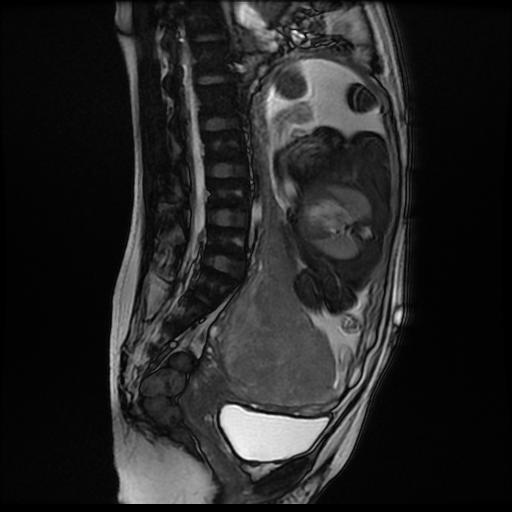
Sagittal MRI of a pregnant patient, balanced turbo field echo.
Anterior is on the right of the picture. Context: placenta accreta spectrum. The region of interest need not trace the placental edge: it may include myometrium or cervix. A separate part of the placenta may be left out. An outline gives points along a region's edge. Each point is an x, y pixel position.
Position of the region of interest for placenta accreta: outline 265,194 244,278 212,324 178,399 192,420 221,399 305,417 328,413 339,399 333,395 329,345 295,303 278,202.
Measurements: From top to bottom the region covers roughly 45% of the picture. At its thickest the region measures about 45% of its long extent.